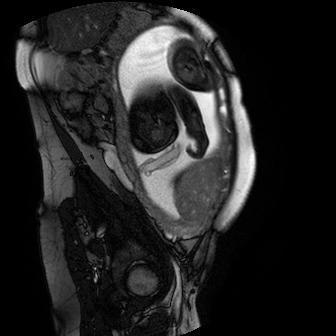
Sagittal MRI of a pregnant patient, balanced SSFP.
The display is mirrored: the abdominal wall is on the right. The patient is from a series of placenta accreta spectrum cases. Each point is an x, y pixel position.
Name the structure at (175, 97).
Fetal limb.
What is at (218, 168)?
Placenta.
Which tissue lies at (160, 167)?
Umbilical cord.
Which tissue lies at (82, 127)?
Maternal bowel.
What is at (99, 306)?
Hip or thigh muscle.